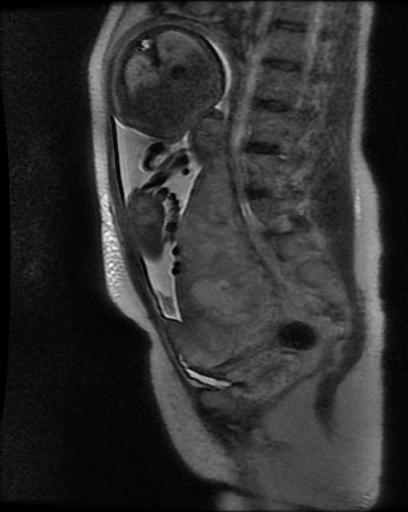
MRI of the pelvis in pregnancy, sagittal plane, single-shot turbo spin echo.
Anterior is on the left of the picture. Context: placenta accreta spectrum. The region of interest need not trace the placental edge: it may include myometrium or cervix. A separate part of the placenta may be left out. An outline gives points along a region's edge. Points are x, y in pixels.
The region of interest for placenta accreta spans about 45% of the picture's height.
Position of the region of interest for placenta accreta: outline (226, 147) (238, 213) (281, 310) (262, 352) (222, 370) (200, 371) (182, 360) (162, 318) (181, 320) (175, 260) (182, 225) (203, 169).